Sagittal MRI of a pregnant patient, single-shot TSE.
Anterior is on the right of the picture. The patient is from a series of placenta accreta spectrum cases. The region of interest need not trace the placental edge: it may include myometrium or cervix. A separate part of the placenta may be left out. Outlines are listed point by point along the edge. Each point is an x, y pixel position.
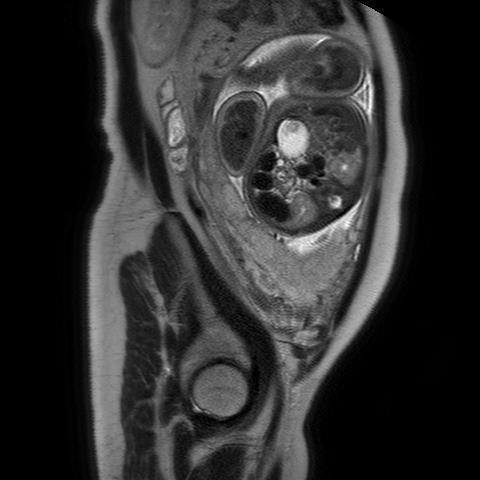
Measurements: From top to bottom the placental region of interest covers roughly 50% of the picture. It takes up about 5% of the picture's area.
Position of the placental region of interest: outline 210,113 195,161 202,201 257,292 265,324 306,355 324,336 354,267 363,235 361,206 339,239 297,256 245,216 215,161.